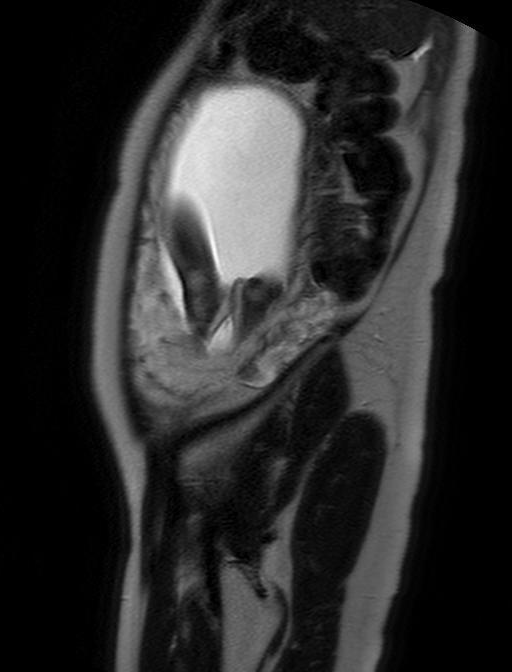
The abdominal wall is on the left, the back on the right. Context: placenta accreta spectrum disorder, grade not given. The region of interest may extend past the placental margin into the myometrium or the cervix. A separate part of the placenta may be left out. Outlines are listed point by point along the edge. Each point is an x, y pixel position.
MRI of the pelvis in pregnancy, sagittal plane, single-shot turbo spin echo.
The placental region of interest is at most about 35% as thick as it is long. From top to bottom the region covers roughly 30% of the picture.
{"placental region of interest": "outline 144,205 153,263 177,321 197,346 239,365 207,389 174,396 140,378 131,358 131,290"}